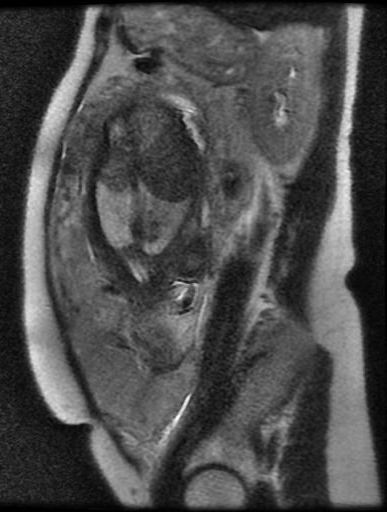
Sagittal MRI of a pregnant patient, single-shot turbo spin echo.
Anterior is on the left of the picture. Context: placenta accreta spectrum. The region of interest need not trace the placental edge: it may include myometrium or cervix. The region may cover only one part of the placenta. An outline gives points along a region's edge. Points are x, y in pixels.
The placenta accreta region of interest spans about 40% of the picture's height. It takes up about 6% of the picture's area.
Position of the placenta accreta region of interest: outline 67,227 81,229 88,260 120,304 122,336 144,374 168,373 198,353 189,390 147,443 109,419 75,361 49,275 53,237.